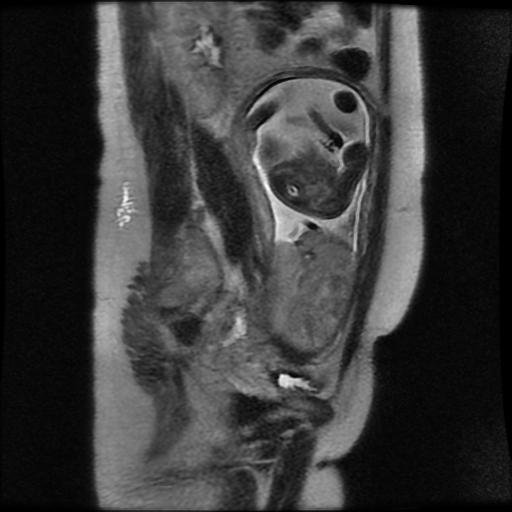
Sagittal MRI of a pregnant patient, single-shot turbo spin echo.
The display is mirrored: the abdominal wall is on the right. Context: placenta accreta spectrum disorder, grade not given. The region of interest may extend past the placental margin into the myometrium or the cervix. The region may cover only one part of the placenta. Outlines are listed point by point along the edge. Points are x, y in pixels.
Measurements: From top to bottom the placental region of interest covers roughly 25% of the picture.
Position of the placental region of interest: outline (327, 231) (277, 244) (272, 252) (260, 300) (263, 331) (288, 355) (318, 356) (351, 299) (355, 254).